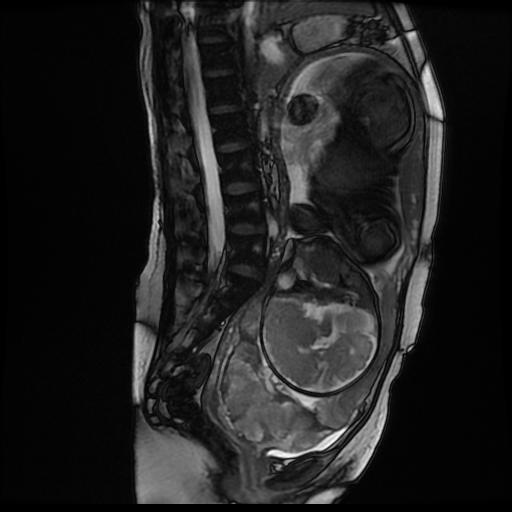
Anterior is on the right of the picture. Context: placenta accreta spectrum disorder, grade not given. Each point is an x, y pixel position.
MRI of the pelvis in pregnancy, sagittal plane, balanced steady-state free precession.
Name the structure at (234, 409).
Placenta.
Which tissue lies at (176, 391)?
Rectum or sigmoid colon.
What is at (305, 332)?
Fetal brain.
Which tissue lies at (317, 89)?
Amniotic fluid.
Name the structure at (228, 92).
Maternal vertebral body.